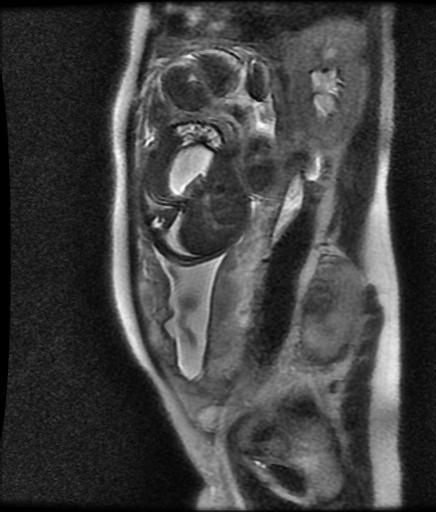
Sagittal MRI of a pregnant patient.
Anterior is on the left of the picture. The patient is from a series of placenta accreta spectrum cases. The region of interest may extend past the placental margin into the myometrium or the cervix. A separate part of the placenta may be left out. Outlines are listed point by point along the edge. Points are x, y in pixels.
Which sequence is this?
Single-shot fast spin echo.
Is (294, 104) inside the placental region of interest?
No, it lies outside the region.
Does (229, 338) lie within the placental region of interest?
Yes, it lies within the region.
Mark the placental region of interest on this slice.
Placental region of interest: outline (261, 195) (276, 213) (255, 337) (240, 378) (222, 394) (205, 391) (200, 384) (206, 375) (211, 306) (220, 268) (257, 216).